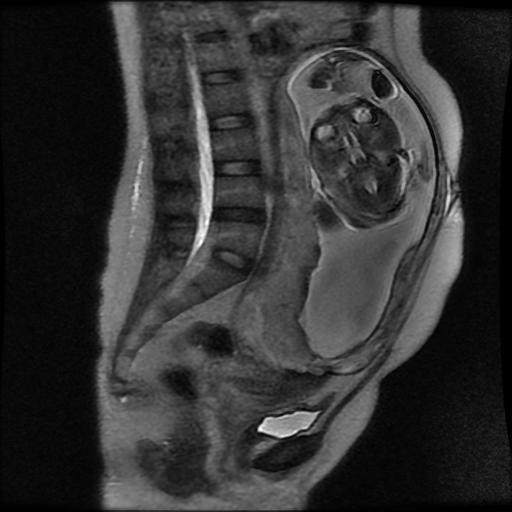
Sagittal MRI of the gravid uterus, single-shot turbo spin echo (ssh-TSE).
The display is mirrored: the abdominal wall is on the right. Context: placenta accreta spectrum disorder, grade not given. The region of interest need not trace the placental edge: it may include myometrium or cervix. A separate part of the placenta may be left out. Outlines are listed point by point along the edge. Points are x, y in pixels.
- From top to bottom the placenta accreta region of interest covers roughly 65% of the picture.
- It takes up about 8% of the picture's area.
Placenta accreta region of interest: outline 282,82 273,147 271,220 258,269 234,306 234,332 249,359 211,366 211,382 219,400 243,409 274,409 297,403 312,395 327,372 353,370 377,357 405,294 417,251 417,247 409,249 383,317 359,348 330,358 312,353 297,317 308,273 318,254 318,239 301,135.